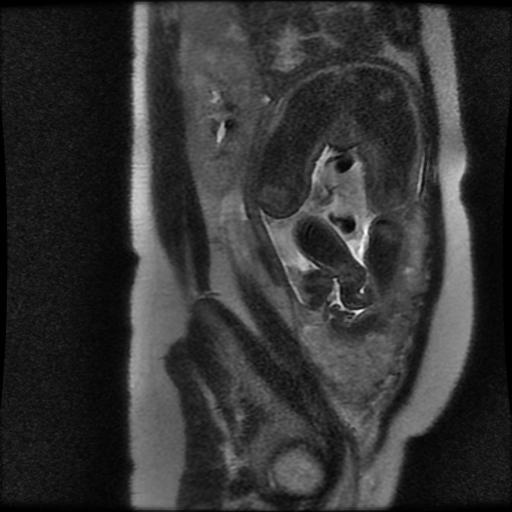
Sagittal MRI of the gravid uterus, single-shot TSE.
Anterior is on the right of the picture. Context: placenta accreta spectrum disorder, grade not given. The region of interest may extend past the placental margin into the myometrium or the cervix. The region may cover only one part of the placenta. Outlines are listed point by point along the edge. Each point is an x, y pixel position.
Placental region of interest: outline (428, 208) (409, 233) (395, 304) (363, 335) (334, 333) (295, 301) (312, 366) (345, 405) (377, 395) (401, 368) (423, 301).
- The region fills about 3% of the picture.
- It spans about 40% of the picture's height.